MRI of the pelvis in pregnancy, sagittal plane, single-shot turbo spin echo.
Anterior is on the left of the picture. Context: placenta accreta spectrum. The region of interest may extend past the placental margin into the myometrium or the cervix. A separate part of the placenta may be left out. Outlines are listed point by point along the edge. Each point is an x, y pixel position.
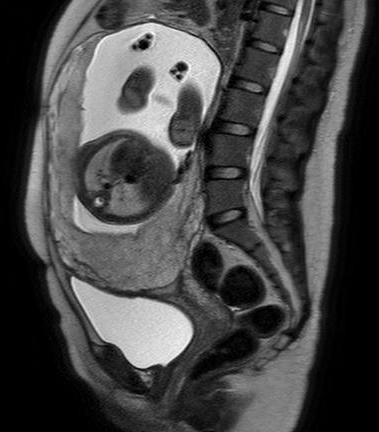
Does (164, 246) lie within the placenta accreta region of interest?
Yes, it is inside.
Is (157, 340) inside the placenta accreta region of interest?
No.
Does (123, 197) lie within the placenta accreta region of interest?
No, it lies outside the region.
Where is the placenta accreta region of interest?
Placenta accreta region of interest: outline 98,40 82,79 80,131 69,200 72,224 89,234 135,234 169,203 178,180 196,154 201,160 203,211 188,270 204,292 233,314 226,325 208,327 190,312 167,302 108,289 80,276 60,259 50,231 49,214 51,92 67,62.